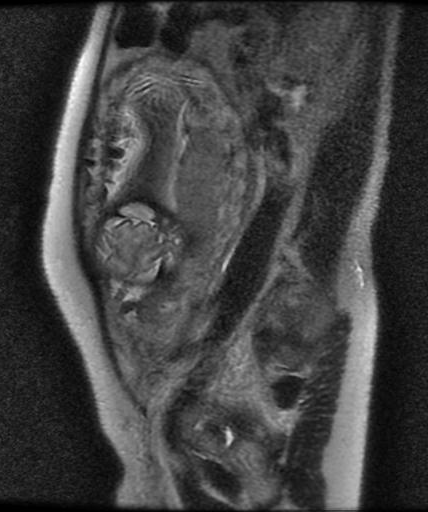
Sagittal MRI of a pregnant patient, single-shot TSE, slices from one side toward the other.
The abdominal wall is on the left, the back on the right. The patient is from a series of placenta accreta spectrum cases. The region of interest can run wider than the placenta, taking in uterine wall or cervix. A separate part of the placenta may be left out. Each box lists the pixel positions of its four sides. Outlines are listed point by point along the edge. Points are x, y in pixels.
Image 1: placental region of interest, outline (208, 85) (244, 126) (250, 208) (199, 321) (177, 352) (153, 361) (117, 354) (105, 327) (111, 300) (139, 306) (155, 286) (171, 284) (186, 262) (177, 170) (193, 110).
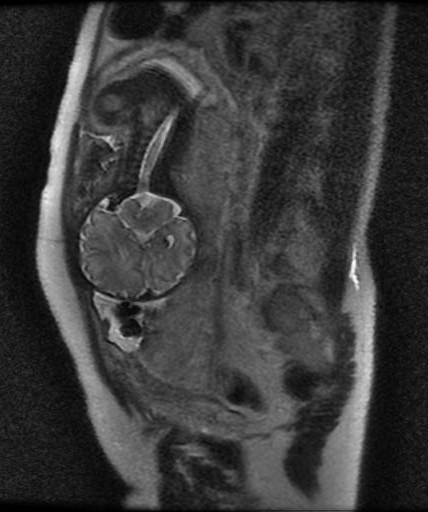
Image 2: region of interest, outline (207, 109) (232, 112) (251, 131) (248, 187) (218, 285) (218, 362) (205, 403) (184, 424) (163, 419) (114, 370) (104, 339) (132, 352) (205, 257) (201, 219) (174, 171).
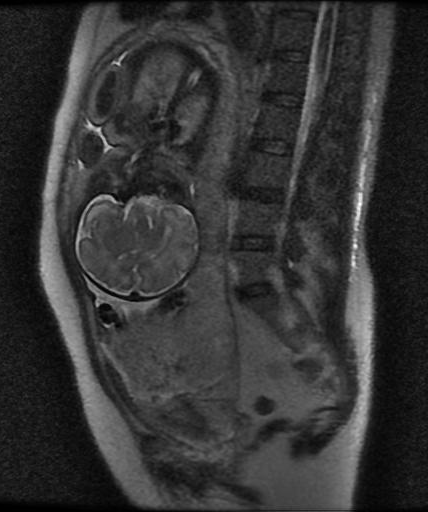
Image 3: region of interest, outline (212, 154) (228, 154) (223, 187) (235, 423) (232, 446) (200, 449) (131, 414) (103, 352) (107, 334) (140, 313) (172, 312) (184, 303) (201, 254) (195, 183).
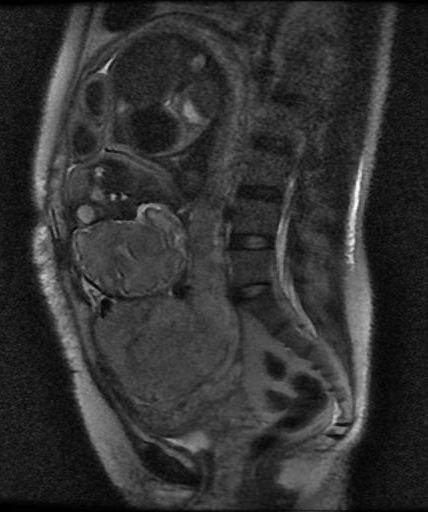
Image 4: region of interest, outline (228, 170) (226, 266) (247, 428) (219, 439) (201, 428) (150, 432) (103, 373) (91, 325) (101, 309) (130, 299) (188, 292) (192, 211) (213, 179).
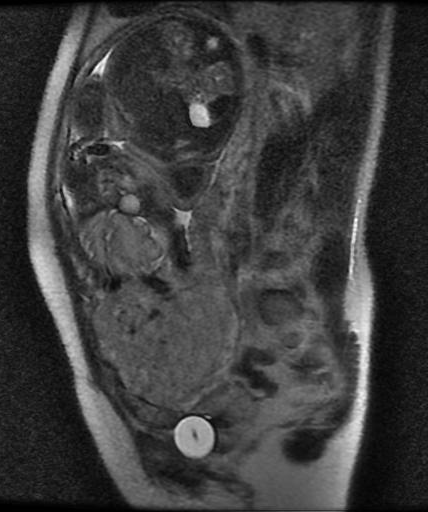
Image 5: region of interest, outline (250, 133) (248, 227) (234, 284) (231, 376) (255, 406) (243, 419) (195, 407) (175, 425) (147, 422) (130, 413) (104, 381) (85, 321) (103, 296) (171, 266) (195, 276) (186, 244) (191, 215).
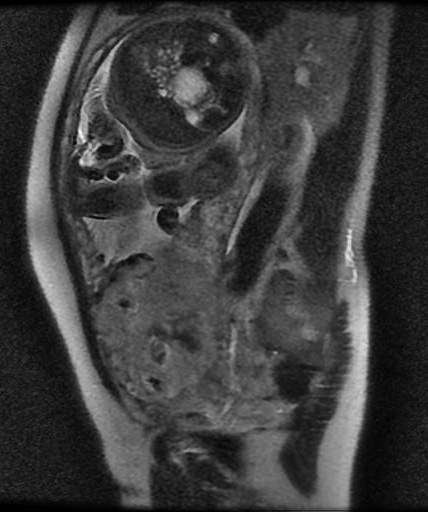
Image 6: region of interest, box left=93, top=244, right=231, bottom=415.
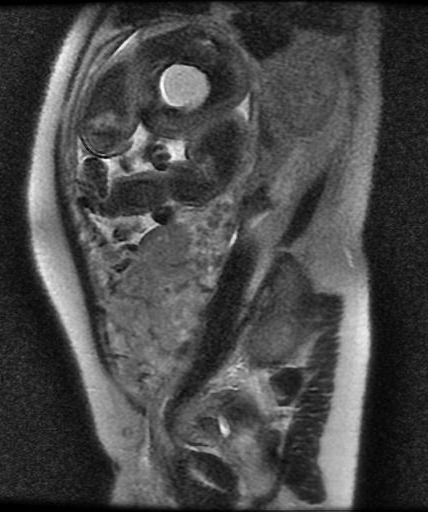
Image 7: region of interest, box left=97, top=218, right=219, bottom=395.